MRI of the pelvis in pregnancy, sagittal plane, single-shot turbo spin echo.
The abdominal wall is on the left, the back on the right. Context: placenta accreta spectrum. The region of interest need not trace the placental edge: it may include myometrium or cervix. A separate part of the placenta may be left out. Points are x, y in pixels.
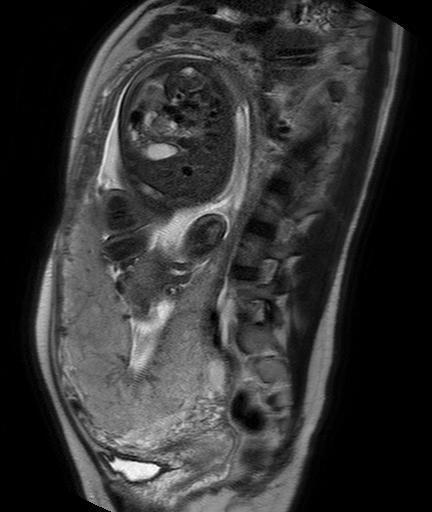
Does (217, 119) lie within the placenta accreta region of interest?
No, it is outside.
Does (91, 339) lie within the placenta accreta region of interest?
Yes, it lies within the region.